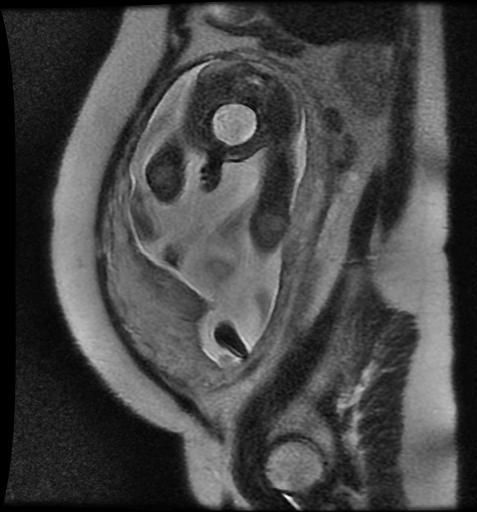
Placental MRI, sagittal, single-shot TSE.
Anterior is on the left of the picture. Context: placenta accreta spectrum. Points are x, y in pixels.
{"subcutaneous fat": "(138, 43), (427, 395) and (424, 454)", "maternal bowel": "(363, 73)", "amniotic fluid": "(196, 229)", "placenta": "(189, 304)"}